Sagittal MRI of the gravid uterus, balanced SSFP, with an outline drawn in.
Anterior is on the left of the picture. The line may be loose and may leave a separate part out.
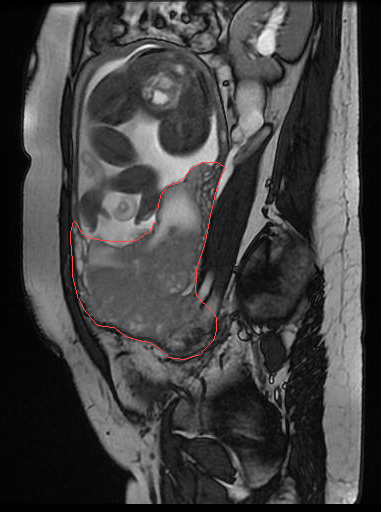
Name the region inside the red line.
The placenta accreta region of interest. It takes up about 8% of the picture's area.